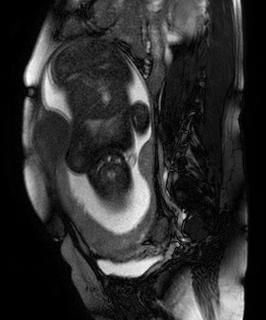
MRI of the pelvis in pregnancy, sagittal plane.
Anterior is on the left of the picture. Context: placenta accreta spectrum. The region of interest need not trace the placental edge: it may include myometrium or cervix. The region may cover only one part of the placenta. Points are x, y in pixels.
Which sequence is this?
Balanced steady-state free precession.
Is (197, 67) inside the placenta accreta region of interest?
No, it is outside.
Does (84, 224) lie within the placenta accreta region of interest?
Yes, it lies within the region.
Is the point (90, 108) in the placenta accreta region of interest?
No, it is outside.